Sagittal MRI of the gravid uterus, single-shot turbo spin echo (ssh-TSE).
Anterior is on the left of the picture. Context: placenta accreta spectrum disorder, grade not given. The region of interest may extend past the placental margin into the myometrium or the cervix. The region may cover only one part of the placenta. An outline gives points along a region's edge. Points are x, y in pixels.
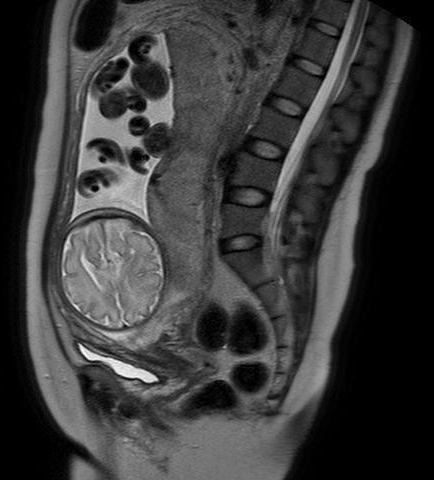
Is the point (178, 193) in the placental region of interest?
Yes, it lies within the region.
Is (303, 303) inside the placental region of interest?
No, it lies outside the region.
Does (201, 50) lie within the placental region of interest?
Yes.
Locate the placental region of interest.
Placental region of interest: outline (182, 5) (226, 26) (239, 45) (243, 70) (210, 190) (211, 278) (202, 298) (193, 301) (172, 298) (167, 241) (153, 221) (148, 196) (169, 147) (176, 109) (166, 17).